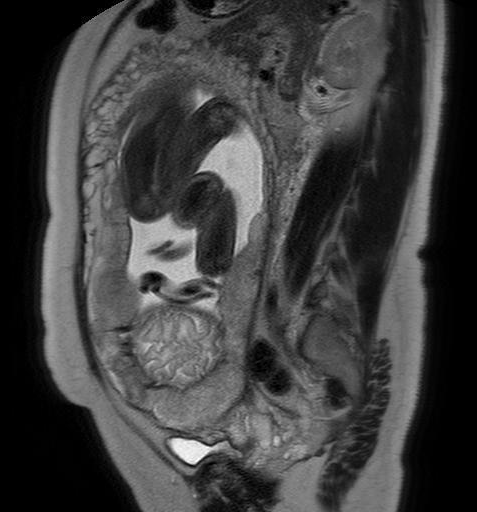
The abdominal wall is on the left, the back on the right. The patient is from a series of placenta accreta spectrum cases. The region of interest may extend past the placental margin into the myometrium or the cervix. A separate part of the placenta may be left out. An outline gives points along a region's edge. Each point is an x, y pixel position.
Sagittal MRI of the gravid uterus.
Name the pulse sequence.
Single-shot turbo spin echo.
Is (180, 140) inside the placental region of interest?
No, it lies outside the region.
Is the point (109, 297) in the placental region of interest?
Yes, it is inside.
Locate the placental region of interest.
Placental region of interest: outline 112,153 130,235 125,265 132,297 123,347 128,369 145,383 186,389 222,357 221,301 234,260 249,244 252,219 264,210 267,248 246,349 246,378 260,400 257,416 236,433 173,430 132,407 103,370 84,326 84,188 89,172.